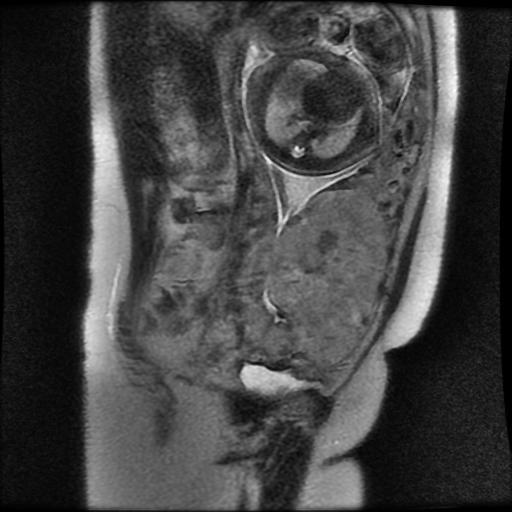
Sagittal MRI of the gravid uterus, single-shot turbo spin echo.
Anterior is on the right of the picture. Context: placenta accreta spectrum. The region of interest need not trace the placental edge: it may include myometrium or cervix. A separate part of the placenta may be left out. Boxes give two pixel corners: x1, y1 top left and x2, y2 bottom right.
Measurements: The placenta accreta region of interest is at most about 45% as thick as it is long. It fills about 10% of the picture.
Position of the placenta accreta region of interest: box x1=224 y1=151 x2=394 y2=382.